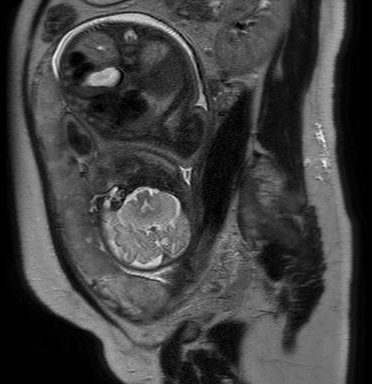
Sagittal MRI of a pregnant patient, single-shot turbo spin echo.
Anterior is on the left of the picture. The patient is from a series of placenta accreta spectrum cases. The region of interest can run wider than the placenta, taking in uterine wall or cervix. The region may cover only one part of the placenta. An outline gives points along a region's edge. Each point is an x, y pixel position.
Placental region of interest: outline 51,50 48,66 62,100 60,137 83,179 93,243 127,274 173,288 171,300 159,314 139,320 99,300 63,247 32,118 34,75.
- From top to bottom the region covers roughly 70% of the picture.